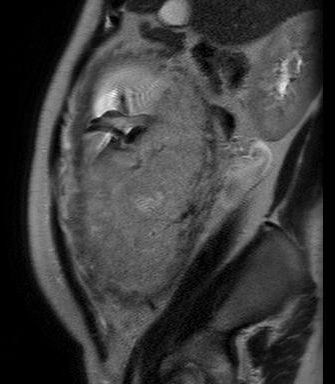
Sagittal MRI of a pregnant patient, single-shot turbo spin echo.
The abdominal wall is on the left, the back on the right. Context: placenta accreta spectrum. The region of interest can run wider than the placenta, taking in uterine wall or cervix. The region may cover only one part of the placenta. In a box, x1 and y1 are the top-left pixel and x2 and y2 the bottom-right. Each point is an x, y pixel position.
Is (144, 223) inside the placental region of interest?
Yes, it is inside.
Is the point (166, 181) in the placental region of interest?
Yes, it lies within the region.
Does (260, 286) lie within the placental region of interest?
No.
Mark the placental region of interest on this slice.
Placental region of interest: box x1=56 y1=72 x2=213 y2=304.